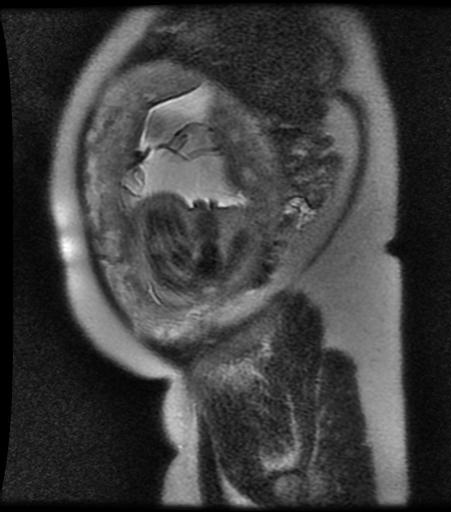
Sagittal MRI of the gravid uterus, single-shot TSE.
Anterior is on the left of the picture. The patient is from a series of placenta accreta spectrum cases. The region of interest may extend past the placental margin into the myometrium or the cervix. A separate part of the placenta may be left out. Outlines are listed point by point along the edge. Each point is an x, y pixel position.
Position of the region of interest for placenta accreta: outline 153,57 192,67 247,108 277,156 284,194 278,238 256,276 235,289 250,197 234,185 216,133 216,86 203,80 154,102 123,185 128,265 138,287 158,305 158,316 149,319 132,317 108,287 88,225 81,166 91,106 119,75.
The region is at most about 20% as thick as it is long.